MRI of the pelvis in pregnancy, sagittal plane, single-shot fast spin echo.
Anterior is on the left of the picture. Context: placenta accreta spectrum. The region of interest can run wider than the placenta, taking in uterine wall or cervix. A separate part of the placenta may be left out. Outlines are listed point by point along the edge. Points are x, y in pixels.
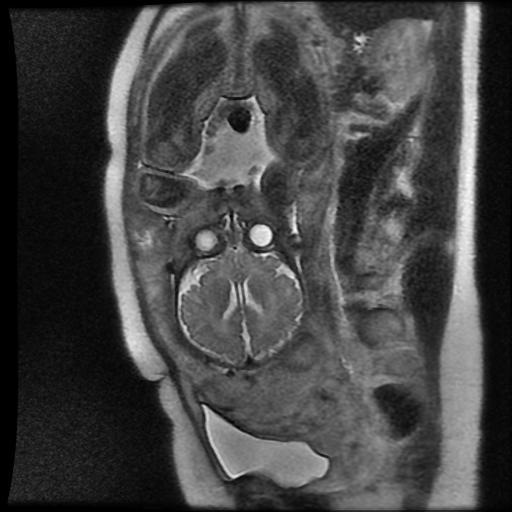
The placenta accreta region of interest spans about 55% of the picture's height.
{"placenta accreta region of interest": "outline (329, 144) (328, 285) (330, 339) (337, 364) (333, 396) (317, 431) (301, 438) (264, 437) (227, 422) (209, 407) (168, 353) (136, 282) (128, 236) (128, 194) (129, 190) (152, 205) (171, 231) (169, 270) (176, 328) (200, 356) (224, 372) (264, 373) (304, 343) (308, 313) (299, 190) (302, 172)"}